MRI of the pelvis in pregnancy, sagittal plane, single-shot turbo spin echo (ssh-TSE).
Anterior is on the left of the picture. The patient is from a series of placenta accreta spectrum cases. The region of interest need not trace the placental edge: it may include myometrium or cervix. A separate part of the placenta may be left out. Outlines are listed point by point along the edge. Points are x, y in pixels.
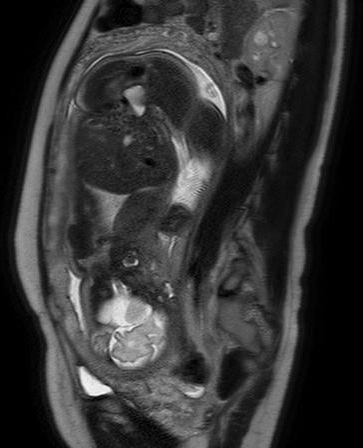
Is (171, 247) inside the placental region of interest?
No, it lies outside the region.
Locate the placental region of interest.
Placental region of interest: outline (67, 115) (68, 147) (58, 243) (67, 278) (68, 308) (91, 358) (102, 370) (121, 377) (133, 377) (171, 369) (173, 378) (186, 391) (186, 400) (174, 409) (140, 408) (128, 395) (115, 390) (80, 359) (60, 325) (51, 299) (43, 253) (43, 217) (56, 125).